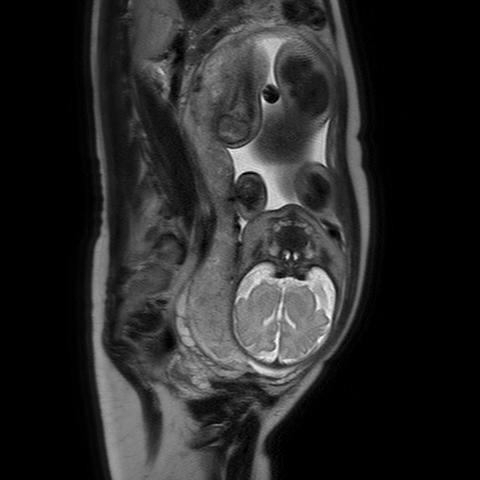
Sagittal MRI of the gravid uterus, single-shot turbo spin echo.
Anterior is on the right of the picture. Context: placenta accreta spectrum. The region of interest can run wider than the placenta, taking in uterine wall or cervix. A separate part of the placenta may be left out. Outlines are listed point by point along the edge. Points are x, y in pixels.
Position of the placental region of interest: outline 236,31 206,51 190,81 183,112 216,227 203,261 186,282 178,321 190,349 218,374 233,377 250,373 228,335 235,235 228,204 227,158 216,142 211,114 216,88 240,38.
- The region takes up about 5% of the picture's area.